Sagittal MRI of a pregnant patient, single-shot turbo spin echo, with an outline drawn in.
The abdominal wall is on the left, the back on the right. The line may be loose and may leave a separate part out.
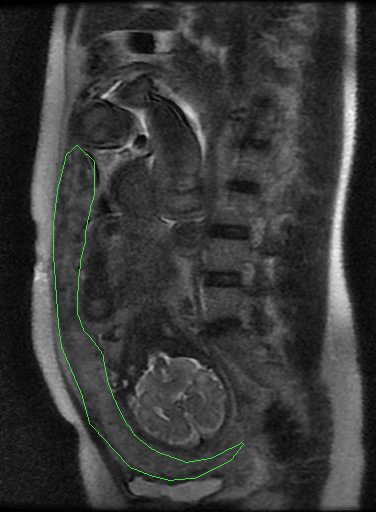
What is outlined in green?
The region of interest for placenta accreta. It is at most about 10% as thick as it is long. It takes up about 5% of the picture's area.